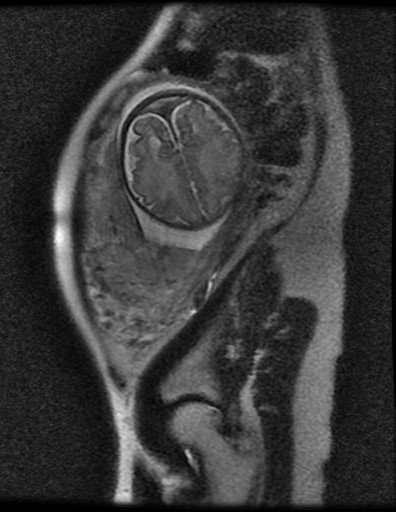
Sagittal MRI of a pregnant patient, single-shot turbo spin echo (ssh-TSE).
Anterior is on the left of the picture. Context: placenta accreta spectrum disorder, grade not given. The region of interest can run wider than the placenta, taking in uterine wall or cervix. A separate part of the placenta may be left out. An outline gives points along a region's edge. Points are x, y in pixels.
Placenta accreta region of interest: outline 120,114 113,153 140,238 203,251 224,233 183,319 155,342 117,341 89,318 82,261 88,156.
From top to bottom the region covers roughly 45% of the picture.